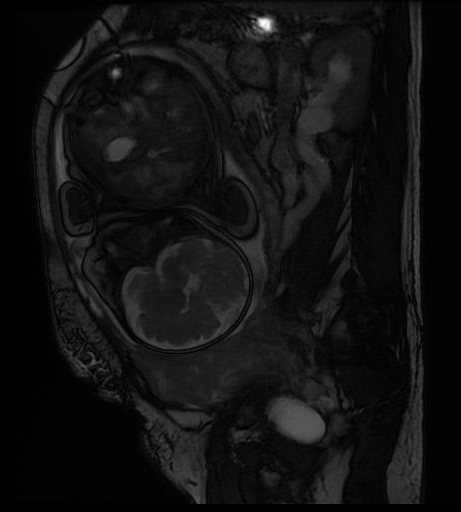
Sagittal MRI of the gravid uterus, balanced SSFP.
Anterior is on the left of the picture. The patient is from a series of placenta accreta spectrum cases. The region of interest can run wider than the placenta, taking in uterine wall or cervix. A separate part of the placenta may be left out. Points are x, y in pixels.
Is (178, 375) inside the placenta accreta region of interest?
Yes, it is inside.